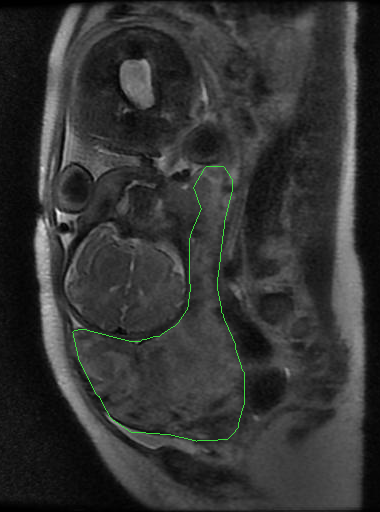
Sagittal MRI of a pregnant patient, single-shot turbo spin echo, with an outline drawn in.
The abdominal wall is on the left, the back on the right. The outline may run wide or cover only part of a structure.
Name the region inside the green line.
The placental region of interest. It fills about 10% of the picture. It spans about 55% of the picture's height.